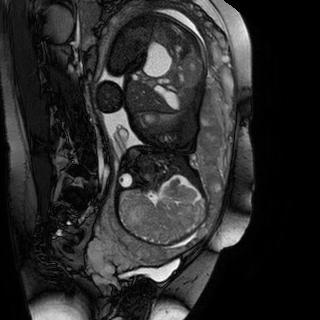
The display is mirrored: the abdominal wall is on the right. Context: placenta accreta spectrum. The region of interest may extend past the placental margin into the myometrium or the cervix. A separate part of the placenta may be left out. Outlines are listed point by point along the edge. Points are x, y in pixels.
Placental MRI, sagittal, balanced turbo field echo.
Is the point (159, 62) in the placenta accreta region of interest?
No, it lies outside the region.
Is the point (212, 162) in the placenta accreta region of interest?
Yes.
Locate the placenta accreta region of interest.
Placenta accreta region of interest: outline (214, 89) (207, 89) (200, 109) (202, 130) (197, 155) (210, 205) (199, 234) (192, 241) (176, 248) (158, 247) (137, 241) (118, 224) (111, 209) (114, 177) (101, 215) (101, 231) (118, 260) (140, 266) (156, 266) (197, 243) (208, 231) (222, 203) (228, 175) (223, 115).